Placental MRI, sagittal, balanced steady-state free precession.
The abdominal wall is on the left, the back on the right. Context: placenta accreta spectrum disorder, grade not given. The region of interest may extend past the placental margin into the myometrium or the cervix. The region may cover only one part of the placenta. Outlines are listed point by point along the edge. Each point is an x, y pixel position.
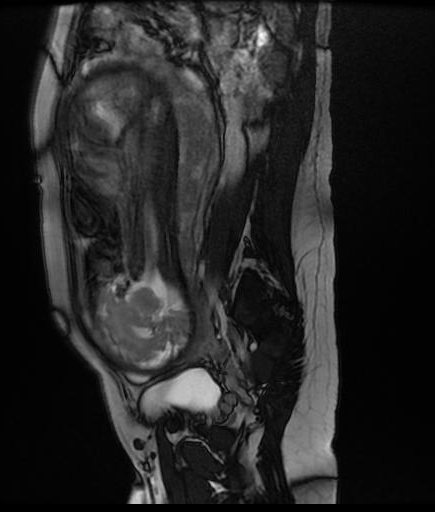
- The placental region of interest spans about 55% of the picture's height.
- It takes up about 3% of the picture's area.
Position of the placental region of interest: outline 163,66 175,68 205,101 220,147 219,169 204,215 204,237 197,258 197,276 210,310 215,344 207,357 190,360 189,347 199,328 178,231 179,114 159,73.